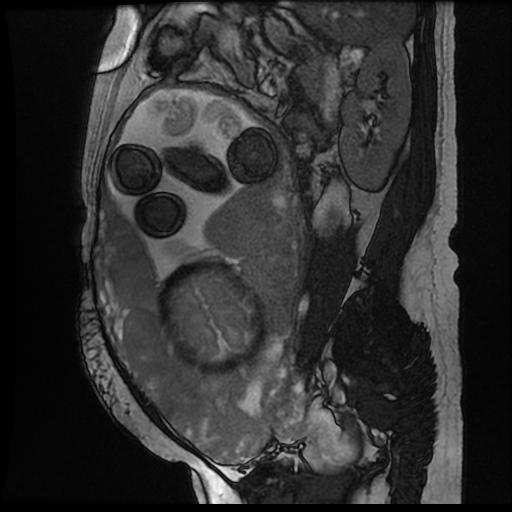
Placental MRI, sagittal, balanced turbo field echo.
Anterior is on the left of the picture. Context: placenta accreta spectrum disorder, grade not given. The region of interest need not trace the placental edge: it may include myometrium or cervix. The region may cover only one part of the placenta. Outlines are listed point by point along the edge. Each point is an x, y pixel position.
Placenta accreta region of interest: outline 287,151 307,232 290,350 294,370 316,403 317,421 311,441 272,436 247,460 220,464 146,396 104,328 96,294 101,196 104,185 148,252 158,325 175,357 194,373 222,373 257,353 268,320 240,257 203,229 225,201 274,176.
The region spans about 60% of the picture's height. It fills about 12% of the picture.